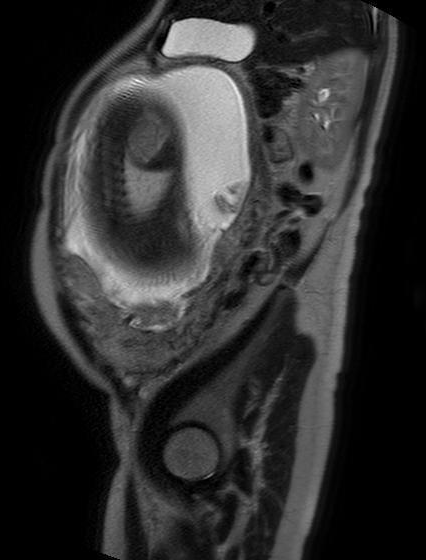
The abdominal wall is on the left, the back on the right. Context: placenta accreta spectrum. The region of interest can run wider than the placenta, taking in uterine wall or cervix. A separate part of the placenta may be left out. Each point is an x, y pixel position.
Placental MRI, sagittal.
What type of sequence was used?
Single-shot turbo spin echo.
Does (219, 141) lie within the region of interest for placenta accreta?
No.
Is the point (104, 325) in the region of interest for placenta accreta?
Yes, it is inside.